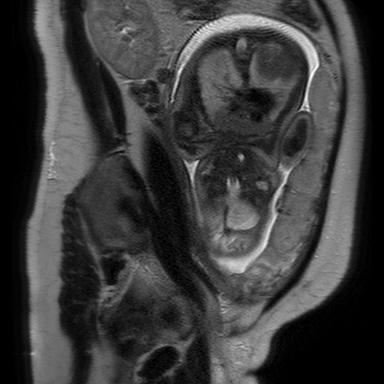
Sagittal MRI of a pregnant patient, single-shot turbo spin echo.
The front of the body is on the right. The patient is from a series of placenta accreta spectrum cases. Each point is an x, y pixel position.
Position of the maternal bowel: (174, 34).
Position of the fetal trunk: (290, 61) and (259, 103).
Position of the iliopsoas muscle: (163, 177) and (169, 229).
Position of the placenta: (297, 197).